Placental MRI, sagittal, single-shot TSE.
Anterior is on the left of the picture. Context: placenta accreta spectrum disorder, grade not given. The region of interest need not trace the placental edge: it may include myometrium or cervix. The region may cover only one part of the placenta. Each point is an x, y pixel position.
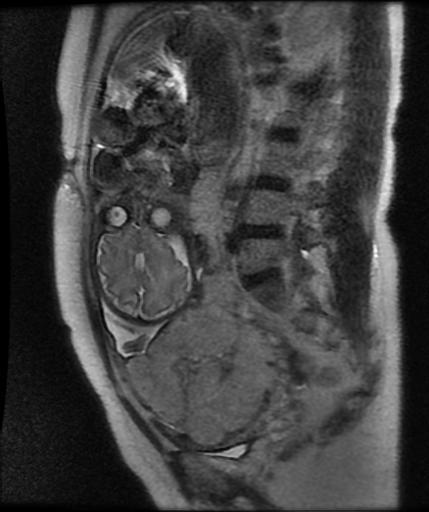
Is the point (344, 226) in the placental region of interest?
No, it is outside.
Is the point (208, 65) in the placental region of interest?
No, it lies outside the region.
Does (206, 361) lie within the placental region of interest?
Yes, it lies within the region.